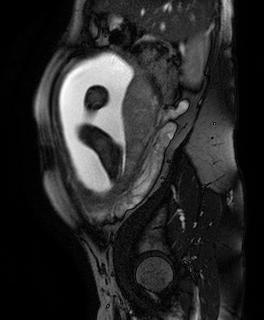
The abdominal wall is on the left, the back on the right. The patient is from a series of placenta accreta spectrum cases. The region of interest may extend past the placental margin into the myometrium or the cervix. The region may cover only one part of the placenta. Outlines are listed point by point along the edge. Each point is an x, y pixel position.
Sagittal MRI of the gravid uterus, balanced steady-state free precession.
From top to bottom the placenta accreta region of interest covers roughly 50% of the picture. At its thickest the region measures about 25% of its long extent.
{"placenta accreta region of interest": "outline 140,67 151,78 156,93 155,124 172,123 175,125 175,133 164,149 160,171 151,189 122,219 118,218 103,225 96,223 85,212 76,195 76,183 91,193 108,195 126,175 127,133 123,104"}